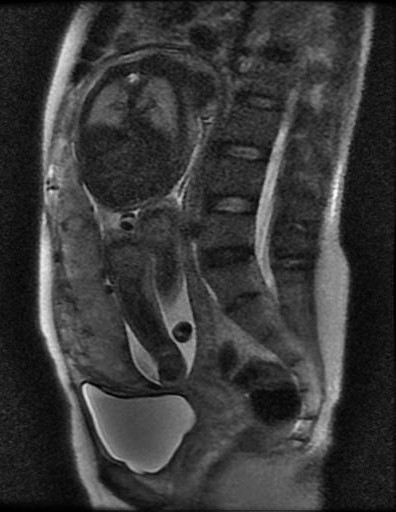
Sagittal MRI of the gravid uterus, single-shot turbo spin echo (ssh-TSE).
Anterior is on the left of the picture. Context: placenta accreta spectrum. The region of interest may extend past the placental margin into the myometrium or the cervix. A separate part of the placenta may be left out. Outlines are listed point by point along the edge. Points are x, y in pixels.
The region of interest for placenta accreta takes up about 8% of the picture's area. At its thickest the region measures about 15% of its long extent.
Position of the region of interest for placenta accreta: outline (72, 90) (71, 163) (91, 209) (105, 284) (117, 308) (130, 358) (153, 383) (163, 386) (194, 377) (205, 364) (218, 366) (224, 382) (239, 391) (249, 407) (234, 423) (221, 426) (198, 420) (190, 403) (174, 392) (114, 394) (87, 380) (69, 358) (54, 312) (55, 254) (47, 209) (47, 164) (62, 106).